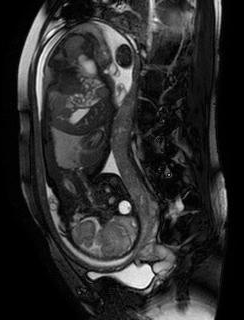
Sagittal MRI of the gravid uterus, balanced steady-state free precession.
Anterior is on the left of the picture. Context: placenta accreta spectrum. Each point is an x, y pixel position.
Maternal bowel: (180, 24).
Fetal trunk: (58, 101) and (89, 160).
Placenta: (118, 145).
Fetal brain: (127, 226) and (80, 233).
Cervix: (167, 257).
Pubic bone: (106, 293).